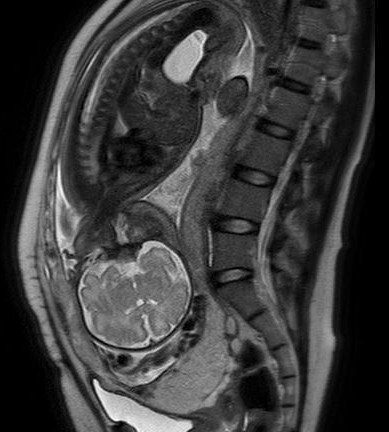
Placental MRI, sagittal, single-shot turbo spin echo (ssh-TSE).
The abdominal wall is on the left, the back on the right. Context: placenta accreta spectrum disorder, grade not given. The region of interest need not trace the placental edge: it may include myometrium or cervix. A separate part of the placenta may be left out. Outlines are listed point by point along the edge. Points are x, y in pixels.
Placental region of interest: outline 250,104 227,151 222,176 204,211 209,281 235,329 234,380 242,399 240,413 239,417 230,422 181,417 146,405 98,381 69,339 48,286 48,268 55,247 62,279 80,321 98,358 113,378 121,386 128,388 150,386 180,361 201,337 206,304 184,249 182,221 186,204 211,143 224,126.
The region takes up about 8% of the picture's area. It spans about 75% of the picture's height.